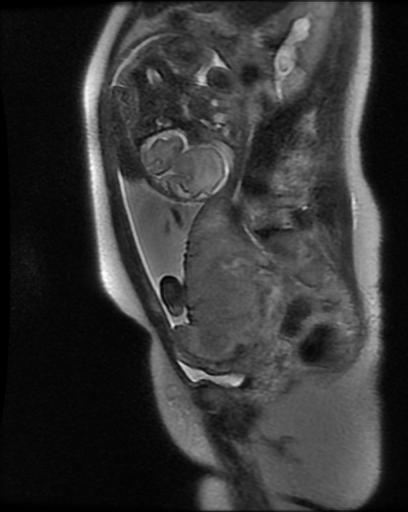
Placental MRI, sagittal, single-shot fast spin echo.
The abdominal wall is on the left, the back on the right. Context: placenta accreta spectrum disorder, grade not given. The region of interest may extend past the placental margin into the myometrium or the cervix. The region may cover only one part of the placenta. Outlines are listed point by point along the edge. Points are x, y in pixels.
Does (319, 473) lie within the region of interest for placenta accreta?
No.
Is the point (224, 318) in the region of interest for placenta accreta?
Yes.
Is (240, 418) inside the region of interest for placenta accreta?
No.
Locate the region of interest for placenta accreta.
Region of interest for placenta accreta: outline (232, 189) (241, 224) (273, 270) (284, 302) (264, 355) (240, 371) (218, 374) (176, 356) (170, 335) (191, 325) (187, 246) (193, 224) (207, 204).